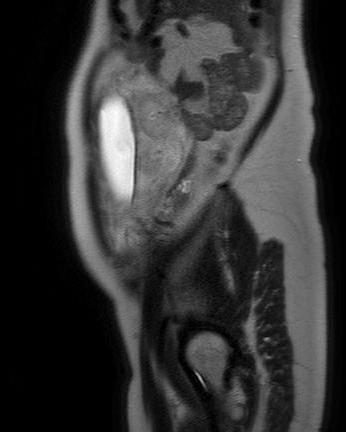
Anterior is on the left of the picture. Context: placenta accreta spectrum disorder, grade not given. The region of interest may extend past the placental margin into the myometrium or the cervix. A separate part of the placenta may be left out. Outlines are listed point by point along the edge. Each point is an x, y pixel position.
Sagittal MRI of a pregnant patient, single-shot fast spin echo.
At its thickest the placental region of interest measures about 40% of its long extent. It fills about 5% of the picture.
Placental region of interest: outline (137, 70) (159, 79) (172, 91) (193, 146) (185, 172) (165, 205) (147, 218) (135, 218) (132, 213) (136, 133) (129, 103) (117, 88) (123, 74).